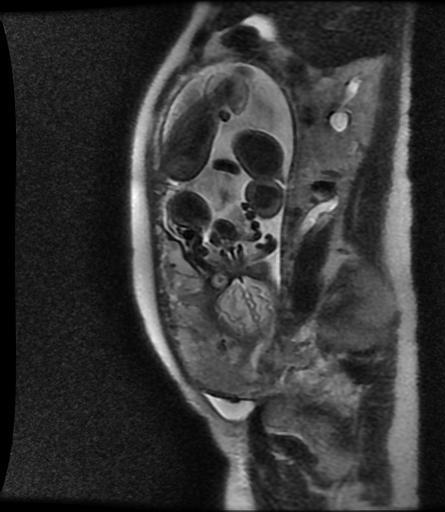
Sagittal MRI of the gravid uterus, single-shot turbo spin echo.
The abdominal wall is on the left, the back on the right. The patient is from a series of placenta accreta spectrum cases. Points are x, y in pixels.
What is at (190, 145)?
Fetal limb.
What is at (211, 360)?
Placenta.
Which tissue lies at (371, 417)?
Gluteal muscle.
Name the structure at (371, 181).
Paraspinal muscle.
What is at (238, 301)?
Fetal brain.